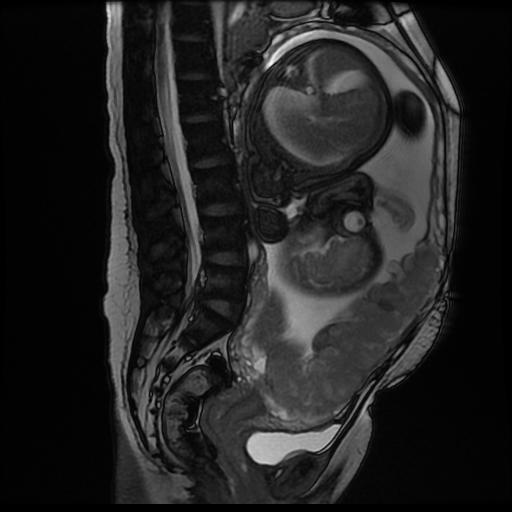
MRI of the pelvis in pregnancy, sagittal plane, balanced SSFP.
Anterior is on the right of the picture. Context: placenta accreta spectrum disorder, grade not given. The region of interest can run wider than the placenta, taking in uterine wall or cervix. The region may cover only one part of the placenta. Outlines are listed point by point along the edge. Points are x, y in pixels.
Position of the placenta accreta region of interest: outline (426, 238) (403, 256) (399, 280) (371, 285) (371, 296) (354, 303) (352, 321) (316, 334) (314, 357) (303, 363) (300, 342) (280, 335) (281, 296) (275, 288) (267, 295) (266, 264) (258, 261) (240, 322) (227, 341) (232, 385) (203, 401) (207, 430) (225, 436) (244, 428) (315, 429) (337, 415) (431, 308) (443, 263).
Measurements: The region fills about 8% of the picture.